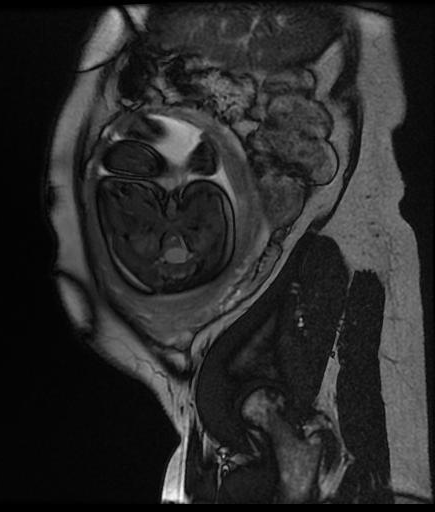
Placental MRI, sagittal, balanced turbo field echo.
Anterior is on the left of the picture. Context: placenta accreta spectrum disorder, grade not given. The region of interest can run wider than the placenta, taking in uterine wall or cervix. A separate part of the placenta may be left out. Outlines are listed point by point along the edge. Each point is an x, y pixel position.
Placenta accreta region of interest: outline (179, 108) (220, 122) (234, 131) (244, 149) (266, 213) (265, 247) (251, 279) (191, 337) (186, 346) (159, 343) (107, 291) (94, 261) (85, 220) (85, 188) (89, 177) (93, 188) (93, 220) (113, 269) (126, 288) (144, 296) (181, 298) (204, 292) (231, 268) (239, 228) (238, 200) (214, 137).
The region takes up about 5% of the picture's area.